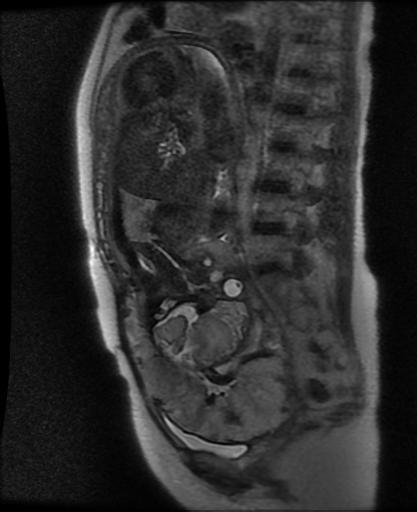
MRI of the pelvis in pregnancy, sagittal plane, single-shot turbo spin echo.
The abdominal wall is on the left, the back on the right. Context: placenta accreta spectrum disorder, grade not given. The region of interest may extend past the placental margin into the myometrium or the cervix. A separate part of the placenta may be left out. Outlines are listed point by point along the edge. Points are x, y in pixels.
- The region of interest for placenta accreta fills about 6% of the picture.
Position of the region of interest for placenta accreta: outline (126, 278) (134, 279) (143, 298) (143, 324) (154, 354) (202, 382) (213, 397) (228, 391) (240, 357) (258, 342) (259, 321) (250, 287) (257, 292) (274, 309) (288, 354) (299, 404) (299, 416) (289, 431) (249, 445) (219, 444) (173, 424) (150, 399) (133, 358) (123, 315).